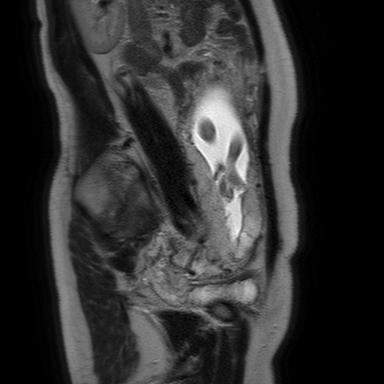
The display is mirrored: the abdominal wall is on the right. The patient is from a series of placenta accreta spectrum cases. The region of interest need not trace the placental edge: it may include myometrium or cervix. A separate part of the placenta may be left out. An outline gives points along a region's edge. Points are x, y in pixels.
Placental MRI, sagittal, single-shot TSE.
The region of interest for placenta accreta takes up about 3% of the picture's area.
{"region of interest for placenta accreta": "outline 253,143 248,168 249,188 244,197 245,226 237,242 231,242 228,237 223,203 205,158 191,144 183,143 200,206 200,232 204,253 206,259 219,271 236,271 250,259 258,247 262,212 259,166"}